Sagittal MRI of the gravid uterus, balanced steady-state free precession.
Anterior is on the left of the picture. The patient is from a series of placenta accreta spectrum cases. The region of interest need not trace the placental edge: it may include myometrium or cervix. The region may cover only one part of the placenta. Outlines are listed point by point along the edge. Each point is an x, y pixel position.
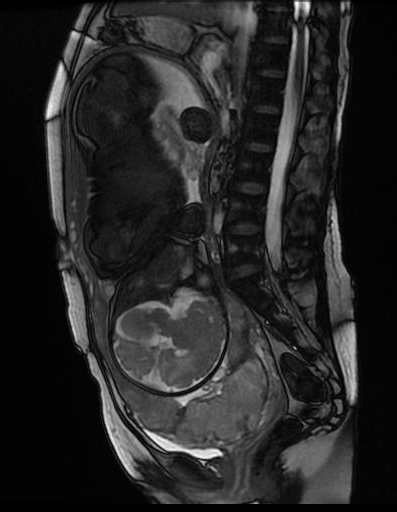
The placental region of interest fills about 6% of the picture.
Position of the placental region of interest: outline 95,279 109,296 105,330 116,371 133,387 178,405 222,382 230,335 222,287 228,290 260,322 288,398 284,414 242,454 188,448 151,432 121,398 101,356 94,335.